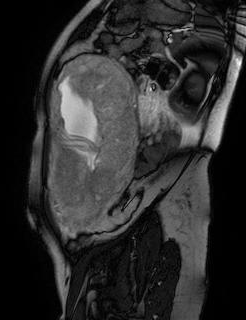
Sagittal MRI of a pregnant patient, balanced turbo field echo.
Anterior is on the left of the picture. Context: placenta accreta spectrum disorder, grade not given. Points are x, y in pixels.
Position of the maternal bowel: (193, 35).
Position of the amniotic fluid: (78, 120).
Position of the placenta: (67, 162) and (92, 181).
Position of the subcutaneous fat: (183, 224) and (183, 299).
Position of the gluteal muscle: (148, 225) and (169, 251).